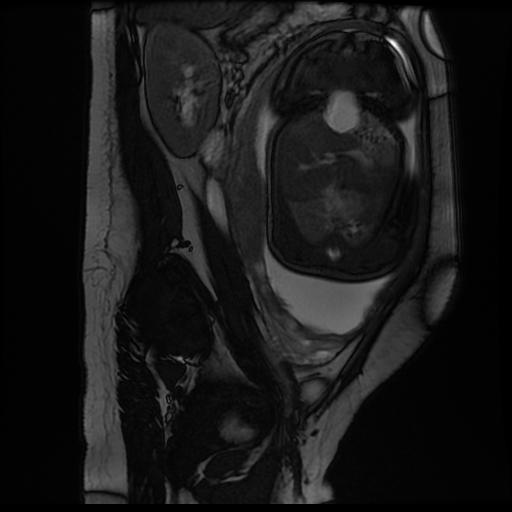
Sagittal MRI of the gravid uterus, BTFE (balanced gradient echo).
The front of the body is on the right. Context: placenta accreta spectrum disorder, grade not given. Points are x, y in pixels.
Position of the maternal kidney: (165, 47) and (185, 142).
Position of the fetal trunk: (309, 136).
Position of the paraspinal muscle: (155, 219).
Position of the gluteal muscle: (140, 414).
Position of the hip bone: (195, 431).